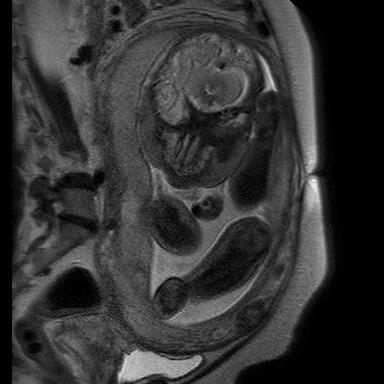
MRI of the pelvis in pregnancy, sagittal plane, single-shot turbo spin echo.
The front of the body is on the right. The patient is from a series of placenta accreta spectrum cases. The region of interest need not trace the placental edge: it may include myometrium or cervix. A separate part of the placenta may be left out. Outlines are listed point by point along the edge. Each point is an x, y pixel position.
The region of interest for placenta accreta takes up about 11% of the picture's area. It is at most about 15% as thick as it is long.
Position of the region of interest for placenta accreta: outline (184, 14) (154, 20) (128, 33) (110, 51) (99, 78) (98, 142) (109, 171) (106, 234) (96, 249) (110, 305) (104, 313) (53, 323) (59, 349) (78, 368) (101, 368) (119, 358) (130, 340) (148, 260) (147, 239) (137, 214) (147, 179) (133, 123) (137, 90) (149, 60) (170, 37) (195, 21).